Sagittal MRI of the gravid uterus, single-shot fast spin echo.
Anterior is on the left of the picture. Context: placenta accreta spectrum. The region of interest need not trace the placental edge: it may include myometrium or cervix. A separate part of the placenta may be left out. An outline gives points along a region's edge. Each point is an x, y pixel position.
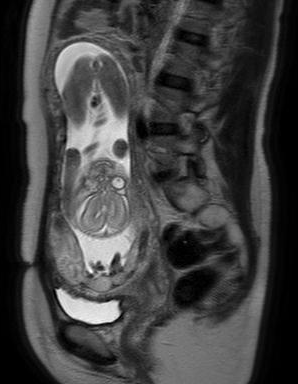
The region of interest for placenta accreta fills about 6% of the picture. It spans about 35% of the picture's height.
Region of interest for placenta accreta: outline 139,167 143,187 155,214 161,260 168,269 169,286 164,297 141,307 118,296 104,299 72,296 52,277 43,251 44,229 54,200 78,245 85,274 112,276 127,266 133,248 135,230 130,213 130,193 133,172.